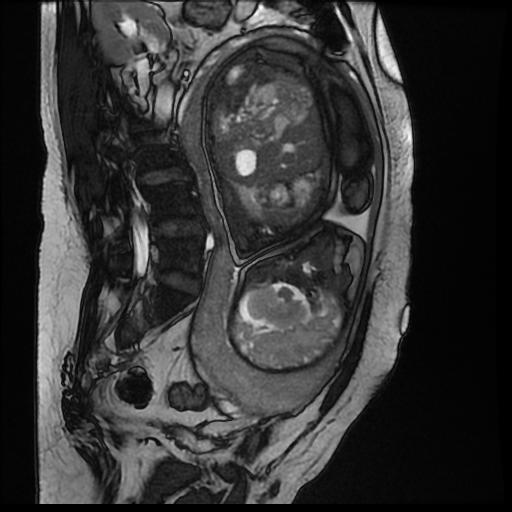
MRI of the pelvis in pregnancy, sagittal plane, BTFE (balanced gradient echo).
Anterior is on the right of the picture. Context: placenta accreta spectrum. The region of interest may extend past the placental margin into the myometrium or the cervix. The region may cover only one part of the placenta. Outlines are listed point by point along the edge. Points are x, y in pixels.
From top to bottom the placenta accreta region of interest covers roughly 65% of the picture.
Placenta accreta region of interest: outline 211,69 198,71 178,103 181,143 195,168 209,228 216,241 201,300 191,321 192,362 209,394 224,412 282,411 296,414 314,400 334,373 344,351 347,332 342,344 327,360 311,370 294,373 265,372 248,366 223,339 222,319 231,283 231,265 224,232 213,205 199,139 199,97.